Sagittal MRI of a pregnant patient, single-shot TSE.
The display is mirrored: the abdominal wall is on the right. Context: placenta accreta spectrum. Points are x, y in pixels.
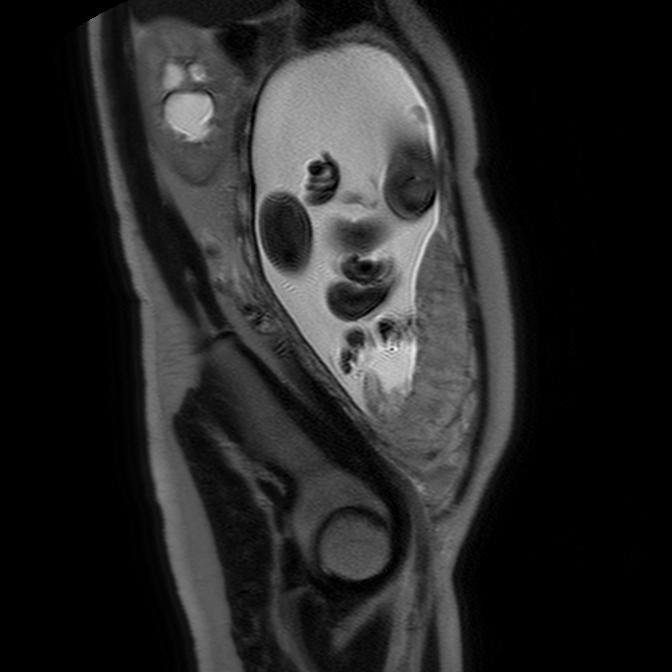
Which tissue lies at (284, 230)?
Fetal limb.
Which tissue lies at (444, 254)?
Placenta.
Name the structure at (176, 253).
Paraspinal muscle.
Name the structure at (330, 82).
Amniotic fluid.
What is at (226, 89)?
Maternal kidney.